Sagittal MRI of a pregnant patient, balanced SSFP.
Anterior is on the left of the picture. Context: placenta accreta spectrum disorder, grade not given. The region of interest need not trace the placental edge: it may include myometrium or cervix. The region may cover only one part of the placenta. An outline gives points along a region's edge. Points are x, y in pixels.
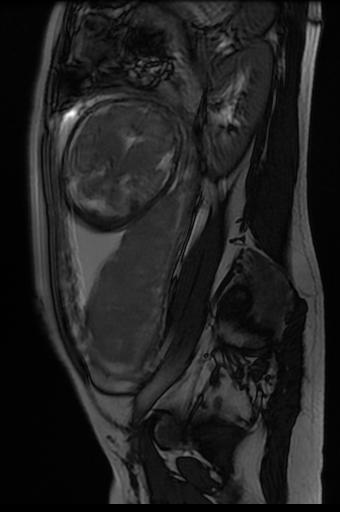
Position of the placenta accreta region of interest: outline 197,183 201,183 197,204 172,271 155,355 132,393 97,388 76,350 105,262 117,256 124,234 164,197.
The region spans about 40% of the picture's height. It is at most about 35% as thick as it is long.